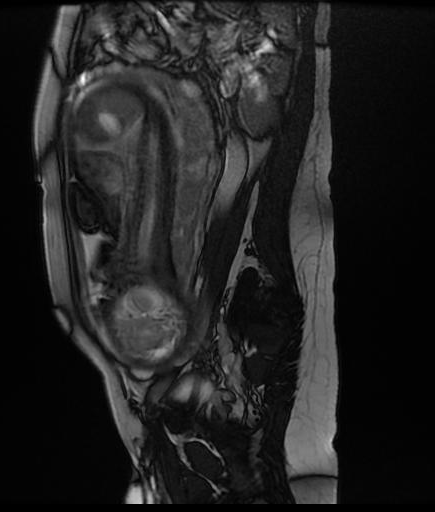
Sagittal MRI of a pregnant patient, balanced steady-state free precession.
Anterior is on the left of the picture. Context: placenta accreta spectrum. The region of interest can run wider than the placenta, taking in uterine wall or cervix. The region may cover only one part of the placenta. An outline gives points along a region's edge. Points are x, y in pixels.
Position of the placenta accreta region of interest: outline 133,67 167,71 179,79 195,80 217,134 220,168 210,198 194,286 187,298 176,271 171,234 186,140 173,109.
- From top to bottom the region covers roughly 45% of the picture.